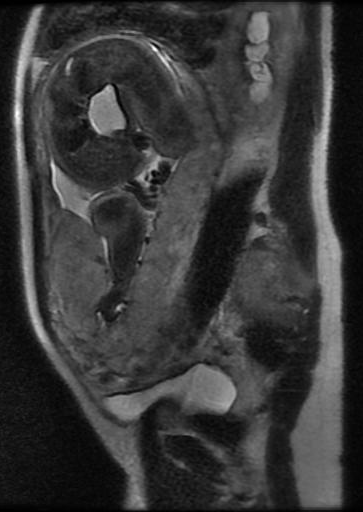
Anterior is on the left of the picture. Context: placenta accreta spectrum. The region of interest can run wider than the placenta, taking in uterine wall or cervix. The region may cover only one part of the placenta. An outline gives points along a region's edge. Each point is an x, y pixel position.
MRI of the pelvis in pregnancy, sagittal plane, single-shot turbo spin echo.
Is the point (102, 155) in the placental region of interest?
No.
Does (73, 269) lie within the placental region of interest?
Yes, it is inside.
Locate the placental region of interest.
Placental region of interest: outline (182, 58) (206, 96) (222, 153) (197, 232) (170, 359) (152, 380) (111, 388) (94, 381) (59, 337) (46, 312) (36, 262) (57, 219) (64, 212) (78, 217) (95, 237) (104, 268) (102, 290) (94, 304) (96, 323) (105, 334) (119, 328) (128, 313) (171, 180) (183, 159) (199, 151) (195, 111) (180, 78).